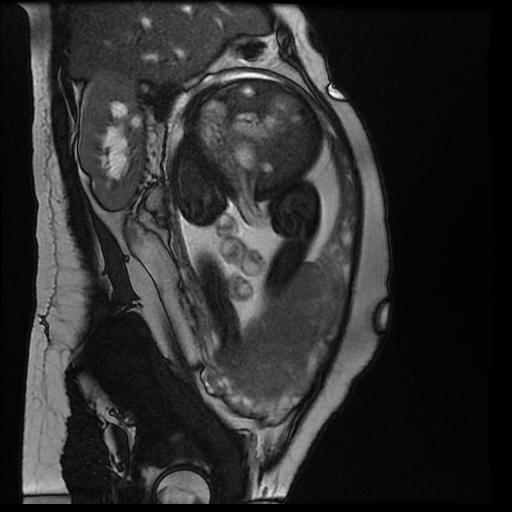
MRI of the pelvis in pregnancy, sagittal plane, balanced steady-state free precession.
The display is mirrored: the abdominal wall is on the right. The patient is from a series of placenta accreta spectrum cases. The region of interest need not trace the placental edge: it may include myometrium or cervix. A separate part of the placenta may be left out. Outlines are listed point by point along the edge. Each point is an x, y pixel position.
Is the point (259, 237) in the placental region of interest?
No, it is outside.
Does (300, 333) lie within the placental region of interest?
Yes.
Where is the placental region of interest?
Placental region of interest: outline (326, 263) (298, 271) (247, 332) (239, 362) (220, 359) (205, 366) (209, 391) (223, 396) (236, 415) (259, 415) (259, 423) (271, 426) (308, 393) (344, 303) (342, 274).